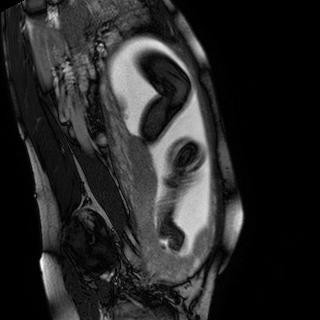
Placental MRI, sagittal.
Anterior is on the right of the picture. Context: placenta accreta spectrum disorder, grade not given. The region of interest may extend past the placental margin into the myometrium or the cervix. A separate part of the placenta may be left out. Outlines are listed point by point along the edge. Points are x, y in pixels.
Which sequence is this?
Balanced steady-state free precession.
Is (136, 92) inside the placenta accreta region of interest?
No.
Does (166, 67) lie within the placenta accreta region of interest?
No, it lies outside the region.
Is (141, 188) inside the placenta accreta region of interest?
Yes.
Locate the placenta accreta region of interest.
Placenta accreta region of interest: outline (117, 129) (109, 129) (107, 132) (109, 151) (115, 174) (134, 218) (141, 248) (142, 271) (147, 279) (167, 284) (180, 283) (206, 260) (212, 248) (214, 232) (209, 227) (202, 228) (194, 252) (183, 258) (177, 258) (159, 246) (154, 238) (151, 222) (151, 203) (157, 178) (145, 144) (141, 138).